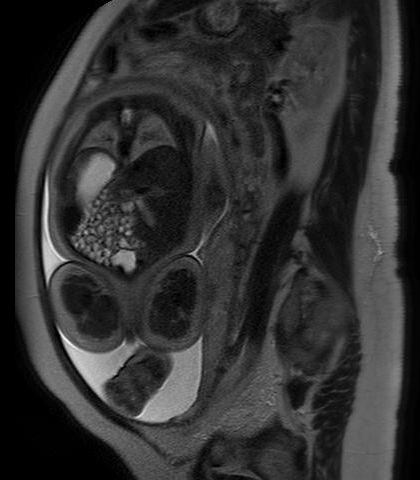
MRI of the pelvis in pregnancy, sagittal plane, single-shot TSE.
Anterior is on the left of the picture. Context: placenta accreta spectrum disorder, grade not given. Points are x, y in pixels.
Paraspinal muscle: (348, 145) and (334, 206).
Fetal trunk: (172, 209).
Iliopsoas muscle: (274, 251).
Placenta: (222, 279).
Fetal limb: (179, 294) and (80, 297).
Amniotic fluid: (174, 398).
Gluteal muscle: (334, 398).